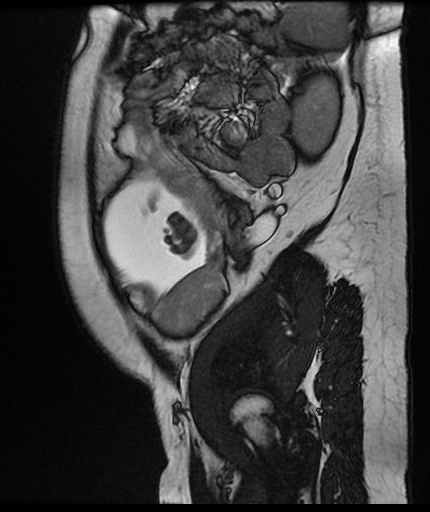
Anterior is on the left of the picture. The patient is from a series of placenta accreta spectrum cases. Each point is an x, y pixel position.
Placental MRI, sagittal, BTFE (balanced gradient echo).
Amniotic fluid: (136, 243).
Subcutaneous fat: (369, 245) and (380, 310).
Placenta: (203, 298).
Iliopsoas muscle: (238, 357).
Gluteal muscle: (342, 363).
Hip bone: (227, 440).